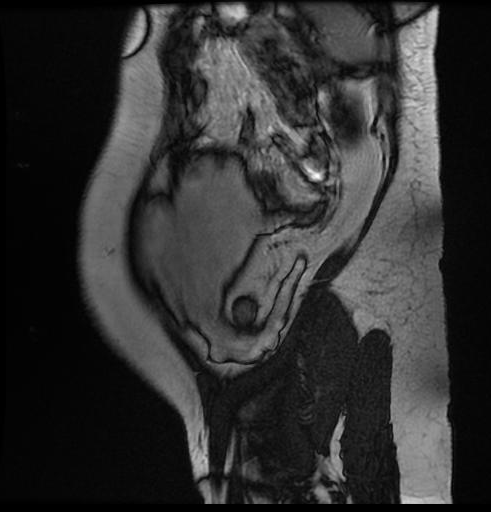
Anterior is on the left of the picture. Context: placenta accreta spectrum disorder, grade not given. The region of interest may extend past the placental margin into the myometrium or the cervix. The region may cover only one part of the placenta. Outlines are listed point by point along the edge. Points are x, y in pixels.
Sagittal MRI of a pregnant patient, balanced SSFP.
The placental region of interest spans about 30% of the picture's height.
Placental region of interest: outline 199,157 235,161 259,216 223,297 207,318 188,320 167,300 142,256 141,219 156,196 179,200 185,173.